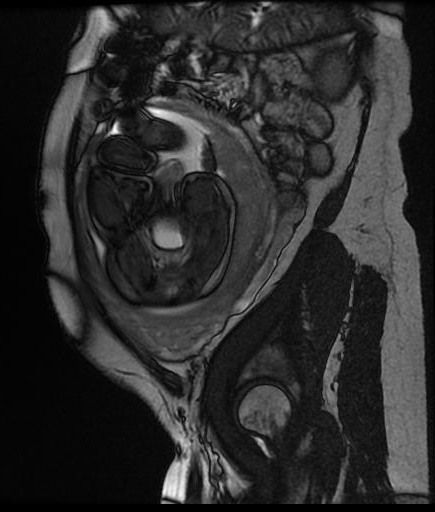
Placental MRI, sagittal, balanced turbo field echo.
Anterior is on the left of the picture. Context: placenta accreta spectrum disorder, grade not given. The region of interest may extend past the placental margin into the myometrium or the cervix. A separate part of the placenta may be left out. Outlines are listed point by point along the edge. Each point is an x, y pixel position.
Region of interest for placenta accreta: outline 209,114 242,128 259,155 275,199 274,228 257,271 218,334 203,343 198,353 183,360 166,360 131,339 94,294 83,263 79,229 89,234 100,271 116,300 133,311 180,316 211,301 222,288 234,258 240,212 237,189 213,151.
- The region spans about 50% of the picture's height.